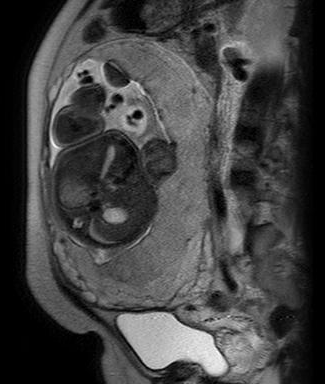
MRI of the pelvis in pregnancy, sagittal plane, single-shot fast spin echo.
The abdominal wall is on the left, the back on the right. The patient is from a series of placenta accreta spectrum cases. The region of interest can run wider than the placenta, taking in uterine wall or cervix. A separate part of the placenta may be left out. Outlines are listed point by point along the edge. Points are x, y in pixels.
- From top to bottom the region of interest for placenta accreta covers roughly 70% of the picture.
- It takes up about 14% of the picture's area.
Region of interest for placenta accreta: outline (141, 39) (172, 50) (200, 80) (214, 108) (206, 148) (213, 239) (210, 288) (173, 309) (110, 308) (89, 295) (91, 270) (100, 269) (149, 233) (180, 156) (154, 99) (127, 67) (115, 59) (80, 53) (111, 40).